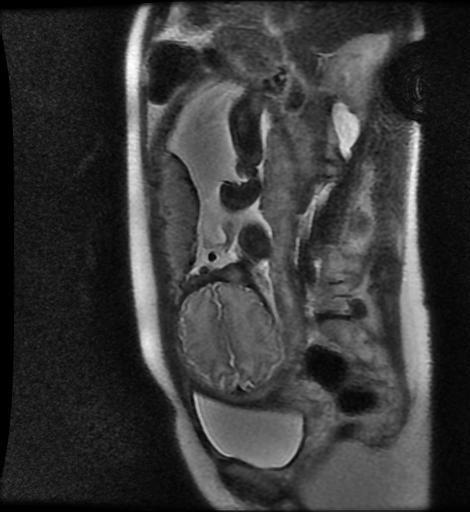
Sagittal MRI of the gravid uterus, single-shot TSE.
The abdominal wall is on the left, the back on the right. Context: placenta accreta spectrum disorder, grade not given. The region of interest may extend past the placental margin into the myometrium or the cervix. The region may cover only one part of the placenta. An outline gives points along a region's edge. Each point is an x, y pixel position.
The region of interest for placenta accreta spans about 55% of the picture's height.
Region of interest for placenta accreta: outline 277,121 280,121 297,171 293,273 304,332 304,351 297,366 297,380 319,385 329,392 322,406 308,410 270,402 279,387 288,353 286,325 274,280 272,225 262,210 267,137.